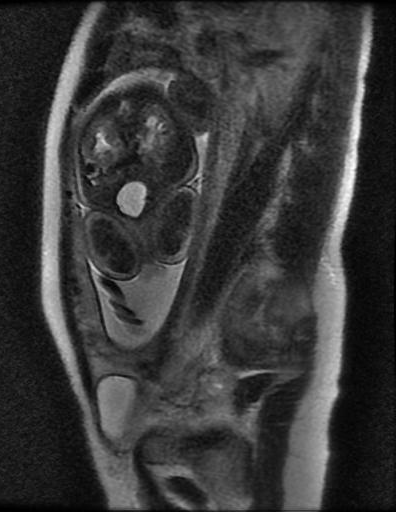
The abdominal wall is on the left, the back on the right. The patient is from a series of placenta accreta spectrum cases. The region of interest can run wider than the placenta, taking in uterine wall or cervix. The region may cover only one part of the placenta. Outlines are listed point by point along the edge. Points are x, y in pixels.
Placental MRI, sagittal, single-shot turbo spin echo.
Region of interest for placenta accreta: outline (75, 126) (72, 144) (75, 187) (89, 273) (105, 333) (122, 351) (132, 351) (140, 350) (166, 331) (153, 357) (142, 369) (135, 372) (109, 367) (87, 353) (77, 336) (67, 284) (65, 257) (66, 148) (67, 139).
At its thickest the region measures about 10% of its long extent.